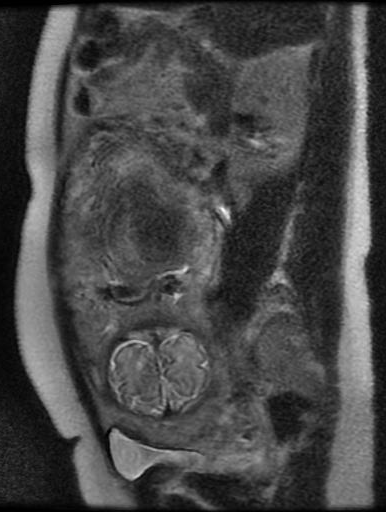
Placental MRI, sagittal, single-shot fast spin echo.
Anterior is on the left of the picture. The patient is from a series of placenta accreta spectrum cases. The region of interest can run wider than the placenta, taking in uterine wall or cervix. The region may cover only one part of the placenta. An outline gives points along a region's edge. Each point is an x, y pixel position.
Region of interest for placenta accreta: outline 99,127 115,134 162,134 164,138 117,163 97,221 94,261 104,289 120,307 99,337 99,384 128,414 165,421 195,414 214,382 225,374 225,403 205,432 196,436 148,440 112,422 87,369 67,297 65,215 82,144.
- The region takes up about 6% of the picture's area.